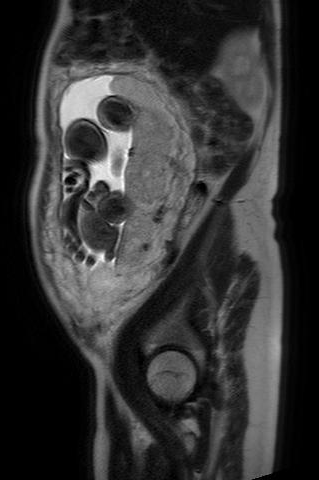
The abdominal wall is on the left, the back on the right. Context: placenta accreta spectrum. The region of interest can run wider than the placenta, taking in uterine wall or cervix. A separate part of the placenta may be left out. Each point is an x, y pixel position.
Sagittal MRI of the gravid uterus, single-shot fast spin echo.
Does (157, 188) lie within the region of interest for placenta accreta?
Yes, it is inside.
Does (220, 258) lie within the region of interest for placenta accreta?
No.
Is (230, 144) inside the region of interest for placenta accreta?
No, it is outside.